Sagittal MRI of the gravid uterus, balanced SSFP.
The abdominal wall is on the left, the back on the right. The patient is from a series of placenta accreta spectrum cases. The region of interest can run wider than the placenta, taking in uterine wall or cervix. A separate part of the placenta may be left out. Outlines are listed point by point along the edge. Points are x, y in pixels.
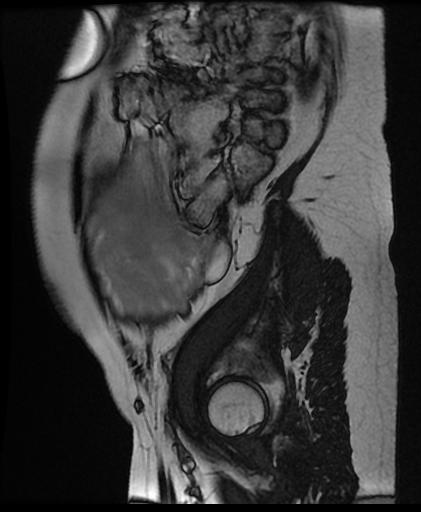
Measurements: From top to bottom the placental region of interest covers roughly 30% of the picture.
Placental region of interest: outline 132,162 144,164 163,206 205,247 201,281 188,305 176,311 133,309 111,300 102,287 93,228 106,191.